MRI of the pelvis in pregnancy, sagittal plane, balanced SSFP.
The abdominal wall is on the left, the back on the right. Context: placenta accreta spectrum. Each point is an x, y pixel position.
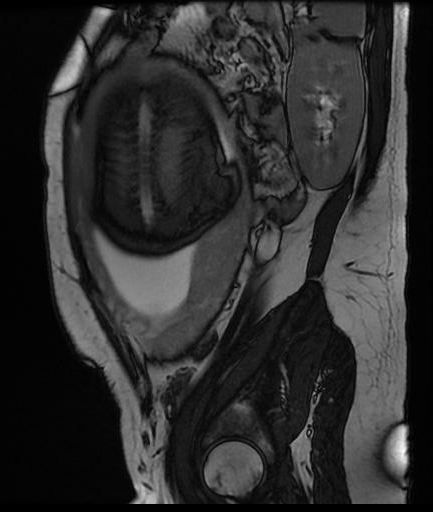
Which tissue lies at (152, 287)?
Amniotic fluid.
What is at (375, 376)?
Subcutaneous fat.
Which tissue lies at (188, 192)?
Fetal trunk.
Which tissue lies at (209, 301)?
Placenta.
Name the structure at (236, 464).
Femoral head.